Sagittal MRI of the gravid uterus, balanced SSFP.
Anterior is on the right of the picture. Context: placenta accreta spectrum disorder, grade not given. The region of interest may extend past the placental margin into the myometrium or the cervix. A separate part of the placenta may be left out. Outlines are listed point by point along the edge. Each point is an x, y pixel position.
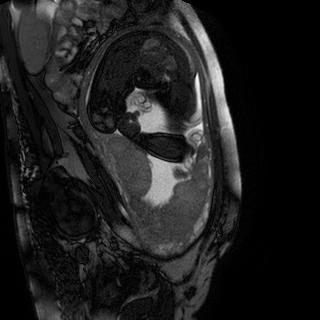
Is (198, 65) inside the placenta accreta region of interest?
No, it lies outside the region.
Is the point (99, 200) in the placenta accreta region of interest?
No.
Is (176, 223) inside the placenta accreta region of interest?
Yes, it is inside.
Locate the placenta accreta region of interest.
Placenta accreta region of interest: outline 111,135 89,138 124,198 141,243 157,259 175,257 200,236 210,218 214,192 211,142 207,139 192,177 176,187 172,202 150,211 137,197 145,193 150,178 144,154 123,138.